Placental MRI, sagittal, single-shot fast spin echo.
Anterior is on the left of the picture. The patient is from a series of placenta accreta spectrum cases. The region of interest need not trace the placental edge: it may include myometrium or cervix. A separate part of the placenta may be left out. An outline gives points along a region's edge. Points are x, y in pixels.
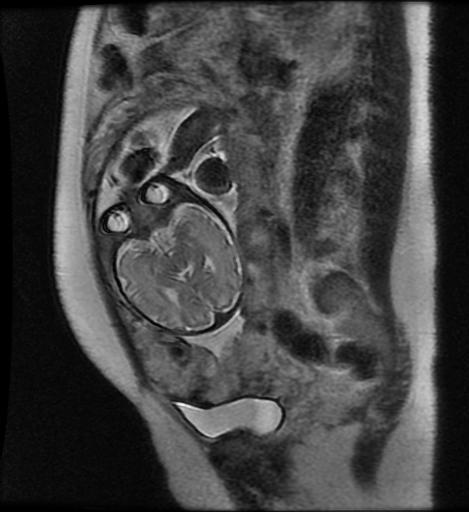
The region of interest for placenta accreta fills about 7% of the picture.
{"region of interest for placenta accreta": "outline (239, 111) (259, 113) (273, 134) (272, 337) (311, 376) (291, 398) (248, 396) (202, 408) (164, 395) (144, 373) (114, 302) (151, 332) (184, 339) (223, 363) (240, 340) (246, 264) (227, 133)"}